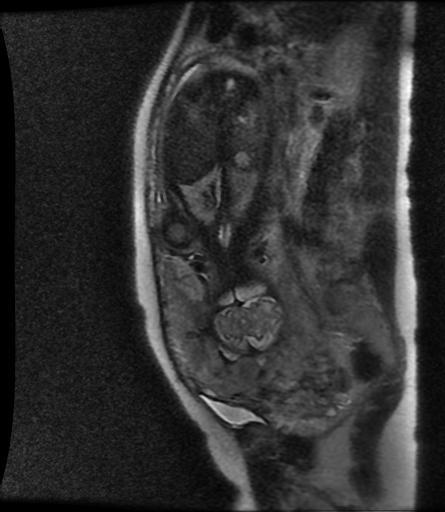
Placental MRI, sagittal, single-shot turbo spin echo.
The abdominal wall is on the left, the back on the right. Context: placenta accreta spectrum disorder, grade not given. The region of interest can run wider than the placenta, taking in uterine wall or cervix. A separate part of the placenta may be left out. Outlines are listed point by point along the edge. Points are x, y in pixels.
Measurements: From top to bottom the region of interest for placenta accreta covers roughly 35% of the picture. It fills about 7% of the picture.
Region of interest for placenta accreta: outline (285, 239) (344, 372) (342, 407) (316, 422) (263, 419) (247, 403) (197, 392) (175, 368) (165, 331) (160, 256) (196, 272) (215, 343) (229, 359) (268, 361) (288, 316) (281, 282).